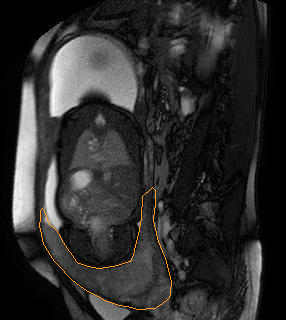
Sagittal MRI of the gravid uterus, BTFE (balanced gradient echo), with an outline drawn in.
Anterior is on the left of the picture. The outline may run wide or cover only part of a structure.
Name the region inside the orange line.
The region of interest for placenta accreta. It fills about 6% of the picture.